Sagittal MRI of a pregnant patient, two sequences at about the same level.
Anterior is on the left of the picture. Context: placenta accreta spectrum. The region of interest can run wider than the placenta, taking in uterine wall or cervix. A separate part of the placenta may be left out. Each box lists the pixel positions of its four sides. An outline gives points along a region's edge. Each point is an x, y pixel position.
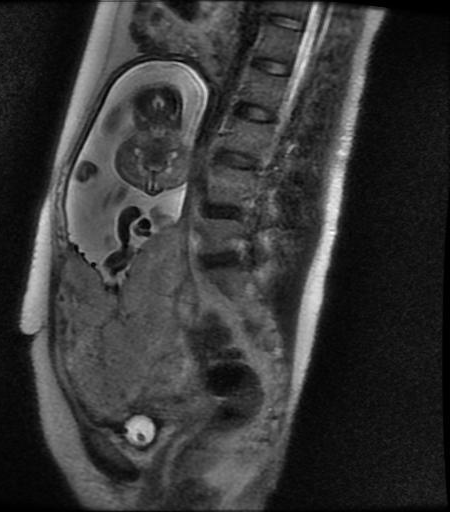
Image 1, single-shot fast spin echo: placental region of interest, box left=55, top=216, right=206, bottom=427.
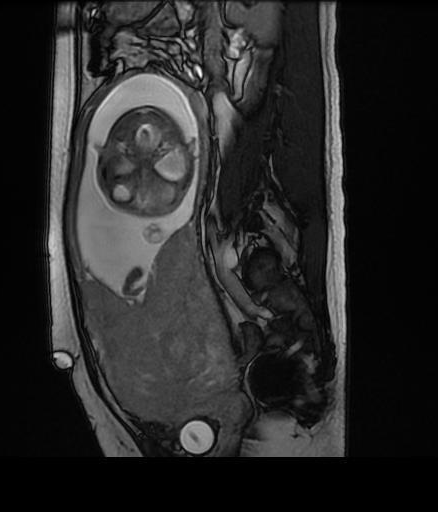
Image 2, balanced steady-state free precession: region of interest, outline (193, 219) (228, 334) (234, 387) (250, 406) (251, 415) (227, 430) (206, 417) (171, 424) (121, 407) (91, 350) (82, 313) (81, 271) (122, 300) (148, 305) (149, 275) (160, 251).